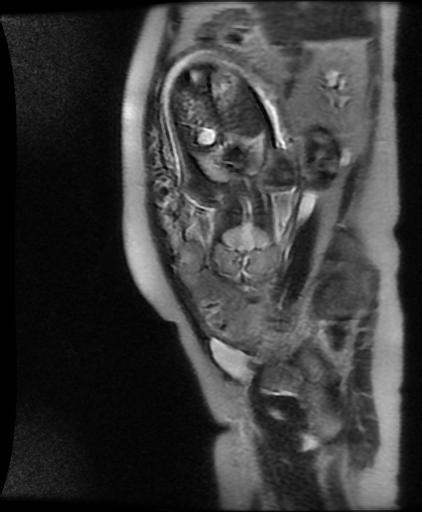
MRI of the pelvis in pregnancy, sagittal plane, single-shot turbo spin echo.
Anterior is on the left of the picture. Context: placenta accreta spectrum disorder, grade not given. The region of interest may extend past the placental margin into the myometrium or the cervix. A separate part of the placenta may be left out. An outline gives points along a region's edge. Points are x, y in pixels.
Measurements: At its thickest the placenta accreta region of interest measures about 30% of its long extent.
Placenta accreta region of interest: outline 164,230 202,245 208,266 249,302 267,299 279,274 281,302 266,358 235,350 208,331 167,264.